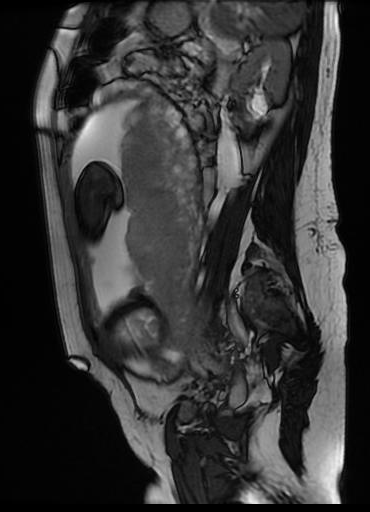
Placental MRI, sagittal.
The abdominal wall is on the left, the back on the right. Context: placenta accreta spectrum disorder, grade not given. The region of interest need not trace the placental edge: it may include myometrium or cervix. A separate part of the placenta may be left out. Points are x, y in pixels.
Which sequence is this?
Balanced turbo field echo.
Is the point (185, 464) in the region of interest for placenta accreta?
No.
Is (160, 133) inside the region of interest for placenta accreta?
Yes, it is inside.
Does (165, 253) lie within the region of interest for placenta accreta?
Yes, it lies within the region.